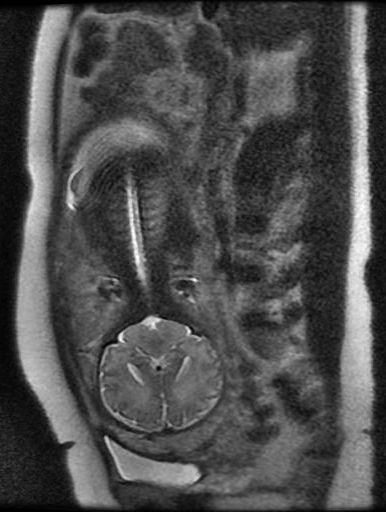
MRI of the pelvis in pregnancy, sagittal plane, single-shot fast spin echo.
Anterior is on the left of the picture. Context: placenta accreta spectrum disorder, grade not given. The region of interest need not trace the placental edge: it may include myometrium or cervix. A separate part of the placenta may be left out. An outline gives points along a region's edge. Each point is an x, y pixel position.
- The placenta accreta region of interest spans about 50% of the picture's height.
- At its thickest the region measures about 20% of its long extent.
Placenta accreta region of interest: outline 64,209 74,213 89,249 117,288 116,308 97,349 94,382 100,406 114,427 135,437 162,438 196,429 236,401 235,419 208,453 179,458 149,456 102,430 62,330 54,295 55,249.